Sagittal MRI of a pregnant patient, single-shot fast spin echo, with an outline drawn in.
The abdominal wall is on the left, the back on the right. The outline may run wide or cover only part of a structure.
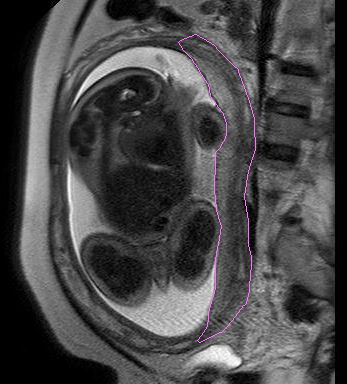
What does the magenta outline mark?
The placenta accreta region of interest. It fills about 6% of the picture.